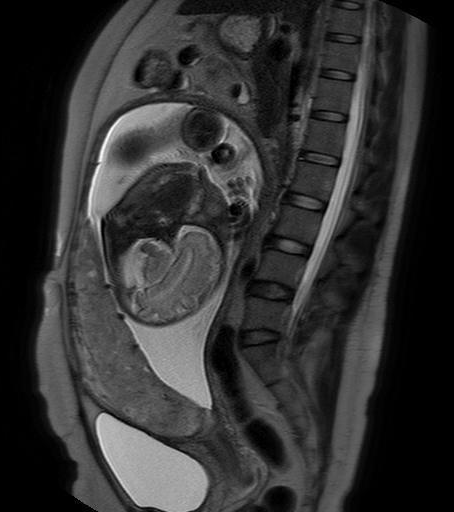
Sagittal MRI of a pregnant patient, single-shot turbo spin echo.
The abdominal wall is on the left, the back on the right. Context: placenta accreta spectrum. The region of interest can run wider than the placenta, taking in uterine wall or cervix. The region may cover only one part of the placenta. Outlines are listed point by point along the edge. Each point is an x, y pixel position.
Placental region of interest: outline 86,218 103,285 153,377 201,411 211,414 223,401 268,467 254,501 232,497 195,456 100,408 86,393 67,288 76,223.
Measurements: From top to bottom the region covers roughly 55% of the picture.